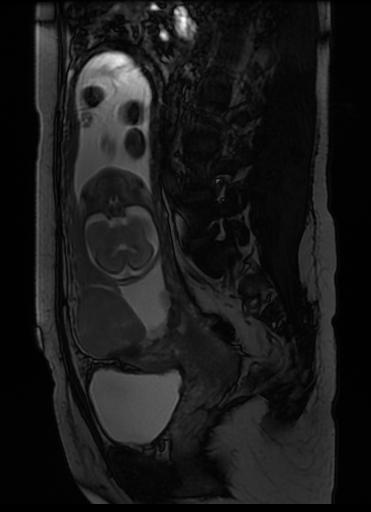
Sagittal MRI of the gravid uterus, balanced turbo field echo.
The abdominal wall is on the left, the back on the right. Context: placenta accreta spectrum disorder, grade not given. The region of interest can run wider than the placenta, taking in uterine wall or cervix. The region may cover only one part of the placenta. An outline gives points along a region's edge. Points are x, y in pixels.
Measurements: The placenta accreta region of interest spans about 45% of the picture's height. It takes up about 8% of the picture's area.
Position of the placenta accreta region of interest: outline 155,183 164,200 183,278 239,366 233,384 220,398 187,406 180,399 178,367 138,373 119,364 99,363 78,350 72,333 63,233 64,195 69,188 92,267 116,286 143,325 145,333 138,344 153,344 162,337 175,299 165,282.